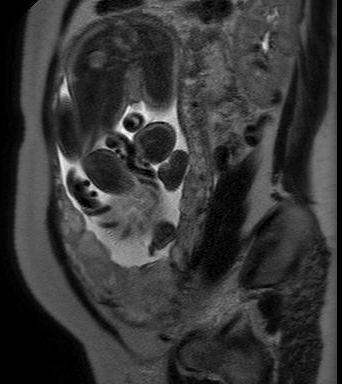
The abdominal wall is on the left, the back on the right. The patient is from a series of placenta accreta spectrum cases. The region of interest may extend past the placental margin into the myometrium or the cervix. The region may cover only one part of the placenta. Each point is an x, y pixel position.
Sagittal MRI of the gravid uterus, single-shot turbo spin echo (ssh-TSE).
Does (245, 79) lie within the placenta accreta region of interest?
No, it is outside.
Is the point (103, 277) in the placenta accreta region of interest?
Yes, it is inside.
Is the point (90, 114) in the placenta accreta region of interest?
No.